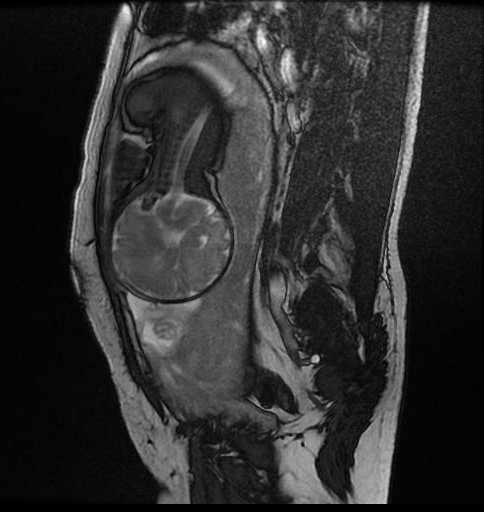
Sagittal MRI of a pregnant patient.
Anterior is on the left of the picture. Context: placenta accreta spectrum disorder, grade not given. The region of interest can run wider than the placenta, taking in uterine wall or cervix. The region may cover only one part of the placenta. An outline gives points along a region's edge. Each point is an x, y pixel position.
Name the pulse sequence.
Balanced SSFP.
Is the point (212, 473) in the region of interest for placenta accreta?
No, it lies outside the region.
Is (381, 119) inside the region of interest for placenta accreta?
No, it is outside.
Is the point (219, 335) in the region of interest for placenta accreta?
Yes, it lies within the region.
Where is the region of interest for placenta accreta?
Region of interest for placenta accreta: outline (236, 108) (263, 109) (272, 135) (273, 175) (251, 282) (244, 394) (260, 407) (259, 421) (224, 420) (216, 413) (179, 416) (153, 389) (144, 344) (157, 356) (170, 355) (231, 267) (238, 223) (219, 181).